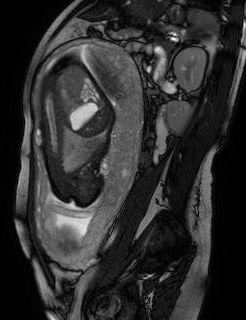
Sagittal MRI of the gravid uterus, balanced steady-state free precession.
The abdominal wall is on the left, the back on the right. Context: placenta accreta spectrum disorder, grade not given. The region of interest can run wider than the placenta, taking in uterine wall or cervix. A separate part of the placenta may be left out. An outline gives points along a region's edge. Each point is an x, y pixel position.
Placenta accreta region of interest: outline 100,41 120,45 137,67 143,108 143,136 132,187 98,258 83,271 60,266 77,256 80,244 104,198 111,169 111,140 126,95 126,87 119,71 97,50 95,42.
The region takes up about 7% of the picture's area.